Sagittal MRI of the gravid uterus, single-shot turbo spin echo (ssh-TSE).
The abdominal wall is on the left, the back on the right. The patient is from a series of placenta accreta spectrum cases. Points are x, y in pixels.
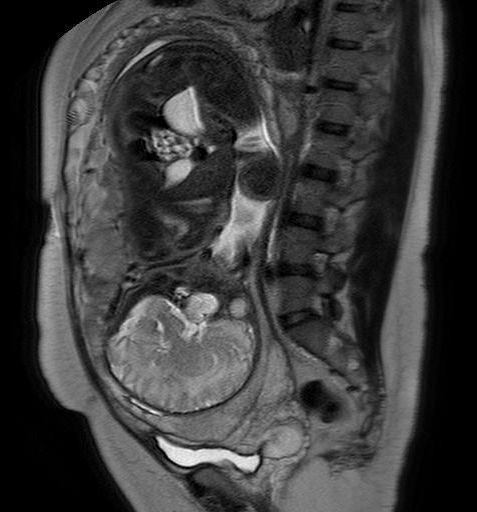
Position of the maternal vertebral body: (340, 107) and (296, 293).
Position of the fetal trunk: (143, 116) and (145, 184).
Position of the subcutaneous fat: (397, 337).
Position of the myometrium: (187, 433).